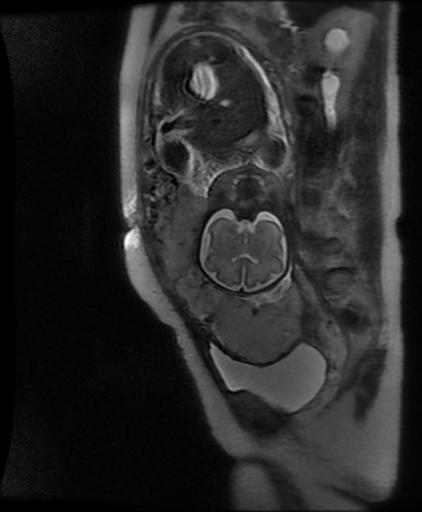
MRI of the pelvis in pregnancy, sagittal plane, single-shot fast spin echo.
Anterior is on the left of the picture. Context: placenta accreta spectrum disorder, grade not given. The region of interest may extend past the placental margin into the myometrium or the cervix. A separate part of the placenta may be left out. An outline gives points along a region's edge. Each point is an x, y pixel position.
From top to bottom the placenta accreta region of interest covers roughly 40% of the picture. It takes up about 7% of the picture's area.
Position of the placenta accreta region of interest: outline (155, 164) (184, 190) (205, 198) (207, 209) (193, 236) (197, 273) (222, 294) (257, 309) (276, 301) (297, 261) (341, 336) (337, 366) (303, 341) (272, 364) (255, 366) (210, 340) (164, 282) (142, 223) (138, 181).